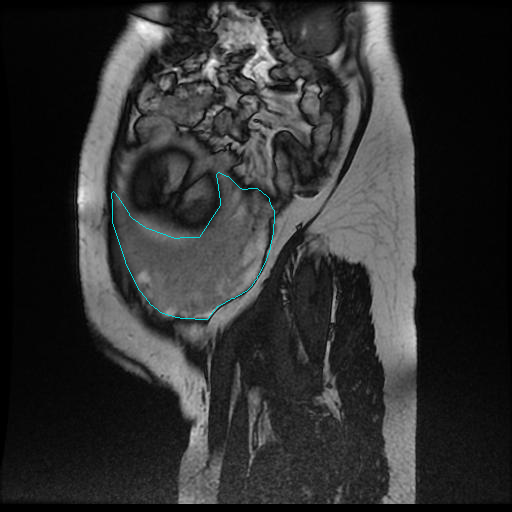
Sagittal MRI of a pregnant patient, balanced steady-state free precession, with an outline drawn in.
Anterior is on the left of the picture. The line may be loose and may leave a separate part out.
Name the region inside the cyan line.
The region of interest for placenta accreta. It fills about 5% of the picture.